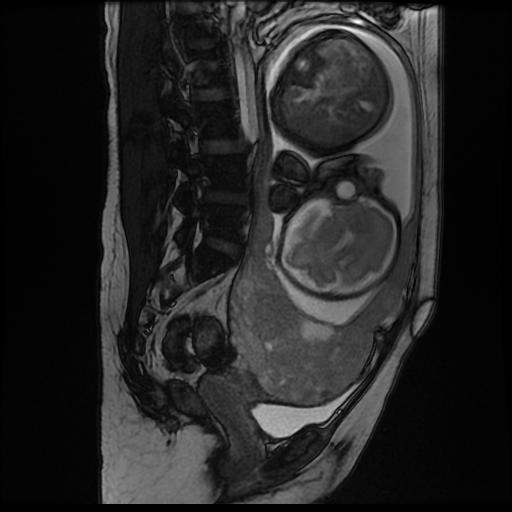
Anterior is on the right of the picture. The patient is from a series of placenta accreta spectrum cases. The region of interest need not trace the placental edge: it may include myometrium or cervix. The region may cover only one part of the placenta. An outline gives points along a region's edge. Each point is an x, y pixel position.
Sagittal MRI of a pregnant patient.
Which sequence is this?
Balanced steady-state free precession.
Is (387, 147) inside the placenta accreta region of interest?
No.
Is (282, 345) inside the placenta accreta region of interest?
Yes, it is inside.
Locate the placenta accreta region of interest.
Placenta accreta region of interest: outline 260,196 247,249 229,289 232,360 204,373 199,383 206,404 235,420 241,420 258,401 321,404 362,379 371,360 375,333 400,311 413,269 415,215 406,225 389,279 362,312 345,323 312,324 280,287 272,260 272,221.